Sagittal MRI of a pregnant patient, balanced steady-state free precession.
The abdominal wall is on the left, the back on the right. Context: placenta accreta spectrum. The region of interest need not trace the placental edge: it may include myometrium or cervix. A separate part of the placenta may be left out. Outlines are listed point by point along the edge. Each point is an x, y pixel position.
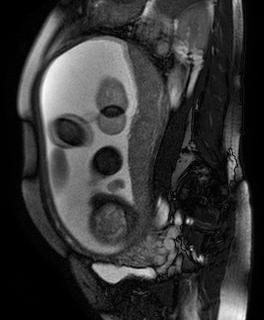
At its thickest the placenta accreta region of interest measures about 15% of its long extent.
{"placenta accreta region of interest": "outline (129, 41) (139, 47) (158, 70) (167, 93) (170, 111) (153, 166) (153, 216) (148, 228) (159, 244) (159, 252) (152, 264) (143, 266) (116, 264) (114, 261) (123, 254) (139, 225) (140, 217) (134, 200) (129, 165) (131, 130) (139, 108) (139, 90)"}